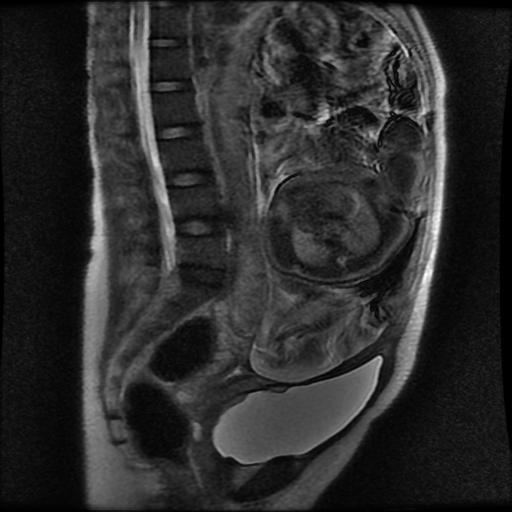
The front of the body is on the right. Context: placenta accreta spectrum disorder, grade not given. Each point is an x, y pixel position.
Placental MRI, sagittal, single-shot fast spin echo.
Fetal brain: (363, 233) and (281, 241).
Cervix: (218, 388).
Rectum or sigmoid colon: (160, 432).
Maternal bladder: (298, 439).